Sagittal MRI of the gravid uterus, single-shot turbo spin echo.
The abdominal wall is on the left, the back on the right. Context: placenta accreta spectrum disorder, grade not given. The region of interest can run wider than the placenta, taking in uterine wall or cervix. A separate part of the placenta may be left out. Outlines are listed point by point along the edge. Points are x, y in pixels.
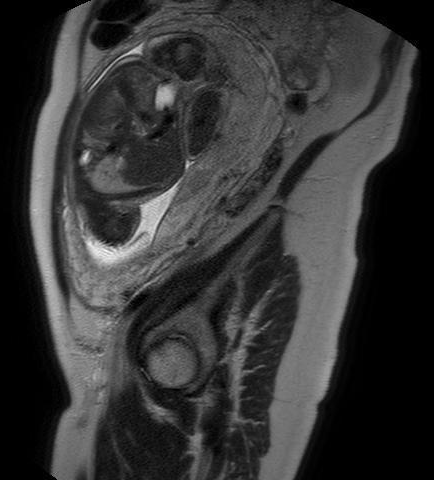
Placenta accreta region of interest: outline 193,12 212,12 226,18 268,49 280,78 282,111 275,140 258,166 194,241 181,254 171,256 163,237 165,214 192,164 213,147 226,125 233,101 233,79 214,41 197,29 169,30 141,40 147,28 162,17.
Measurements: From top to bottom the region covers roughly 50% of the picture. At its thickest the region measures about 20% of its long extent.